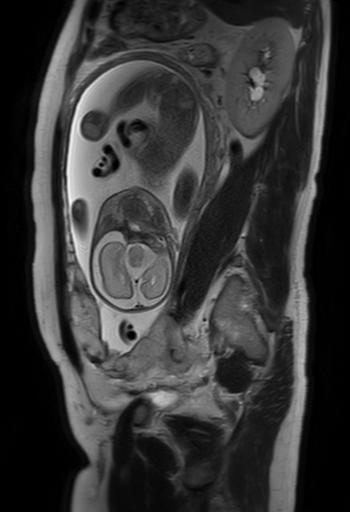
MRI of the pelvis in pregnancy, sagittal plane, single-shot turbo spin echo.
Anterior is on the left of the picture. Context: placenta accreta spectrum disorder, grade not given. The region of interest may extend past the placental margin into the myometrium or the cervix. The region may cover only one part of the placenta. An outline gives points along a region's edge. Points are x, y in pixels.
Position of the placental region of interest: outline 72,263 91,292 97,312 98,335 105,350 110,355 127,354 166,309 188,358 185,377 159,382 116,380 90,358 70,325.
Measurements: The region fills about 3% of the picture. From top to bottom the region covers roughly 25% of the picture.